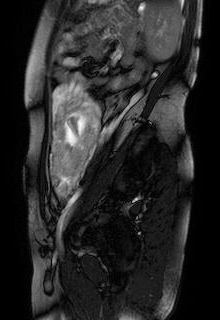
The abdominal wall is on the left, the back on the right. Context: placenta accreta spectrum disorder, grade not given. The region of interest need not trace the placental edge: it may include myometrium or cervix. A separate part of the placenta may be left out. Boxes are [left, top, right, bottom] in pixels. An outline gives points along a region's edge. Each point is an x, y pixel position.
MRI of the pelvis in pregnancy, sagittal plane, balanced steady-state free precession, slices from one side toward the other.
Image 1: placental region of interest, outline 61,103 63,107 62,131 64,141 67,141 71,146 79,138 86,126 87,117 84,114 84,107 94,105 97,106 99,112 98,137 95,149 77,184 64,201 58,197 53,188 49,159 54,122.
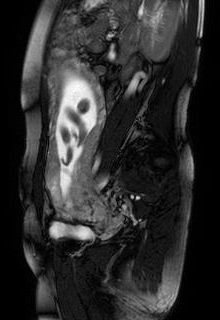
Image 2: region of interest, outline 98,124 101,129 93,154 92,182 109,209 102,232 95,232 92,224 73,217 71,221 60,218 54,210 45,181 47,146 52,137 56,145 59,189 63,202 69,193 74,166 85,141.
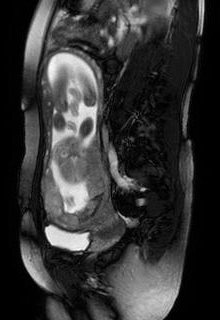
Image 3: region of interest, outline 100,132 100,146 107,159 111,200 125,222 123,232 116,239 107,242 92,241 89,230 66,230 45,220 46,212 41,193 43,172 48,167 59,189 61,208 66,213 77,213 86,206 88,149.
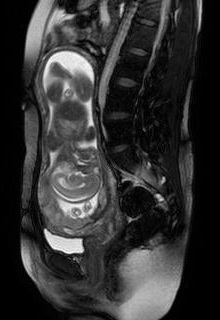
Image 4: region of interest, outline 100,149 116,180 116,191 123,216 121,226 108,240 101,243 95,243 85,236 68,237 55,234 46,225 37,197 42,150 48,159 47,182 51,195 59,207 73,220 83,220 92,217 96,211 96,201 103,186.
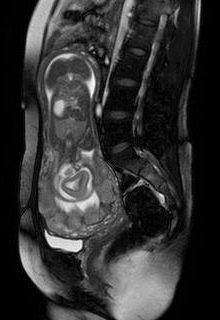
Image 5: region of interest, outline 47,147 53,156 50,188 56,205 64,213 69,210 77,210 83,214 93,204 99,206 101,200 95,191 94,168 94,154 98,152 115,173 120,200 127,218 125,225 118,232 93,240 74,239 49,233 44,216 38,209 38,178 42,156.
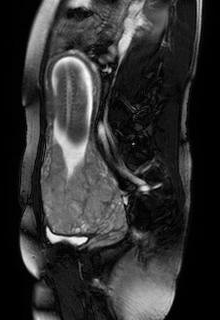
Image 6: region of interest, box [41, 137, 126, 239].
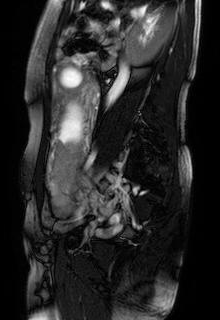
Image 7: region of interest, box [46, 138, 89, 217].
The region is largest on image 6.